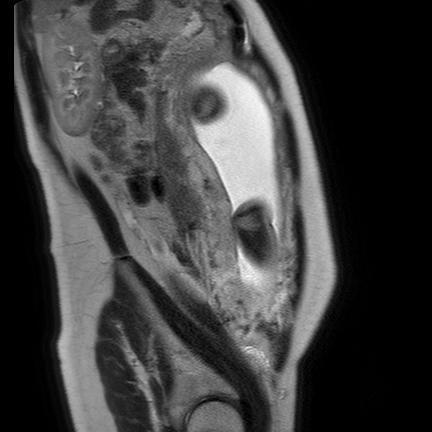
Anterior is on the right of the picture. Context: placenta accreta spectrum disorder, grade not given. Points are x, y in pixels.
Sagittal MRI of a pregnant patient, single-shot fast spin echo.
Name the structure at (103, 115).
Maternal bowel.
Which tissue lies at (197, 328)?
Hip bone.
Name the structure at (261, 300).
Placenta.
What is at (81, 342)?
Subcutaneous fat.
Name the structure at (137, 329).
Gluteal muscle.